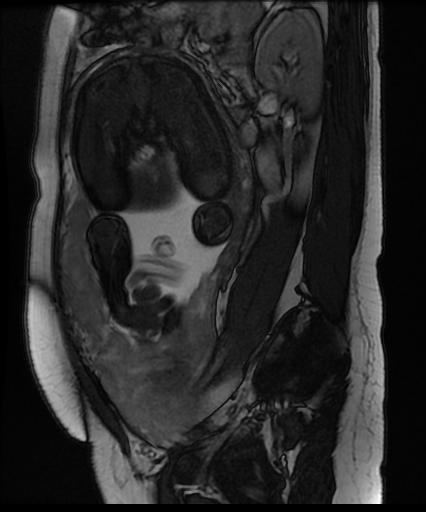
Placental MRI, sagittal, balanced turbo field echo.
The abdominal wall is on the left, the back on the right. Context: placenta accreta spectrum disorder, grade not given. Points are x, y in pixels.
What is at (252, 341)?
Iliopsoas muscle.
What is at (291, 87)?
Maternal kidney.
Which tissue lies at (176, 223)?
Amniotic fluid.
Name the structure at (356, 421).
Subcutaneous fat.
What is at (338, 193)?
Paraspinal muscle.